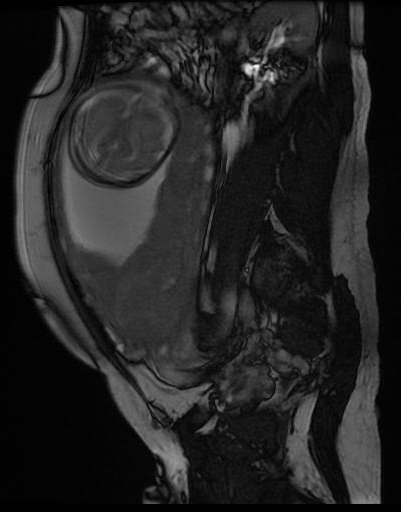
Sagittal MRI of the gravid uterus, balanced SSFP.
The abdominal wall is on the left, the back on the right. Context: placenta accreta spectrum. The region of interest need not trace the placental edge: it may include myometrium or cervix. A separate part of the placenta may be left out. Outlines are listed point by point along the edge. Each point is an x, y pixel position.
Position of the placenta accreta region of interest: outline 174,92 200,106 214,125 213,210 191,319 163,353 131,358 84,296 69,263 69,237 111,264 122,264 145,242 183,124.
- The region is at most about 35% as thick as it is long.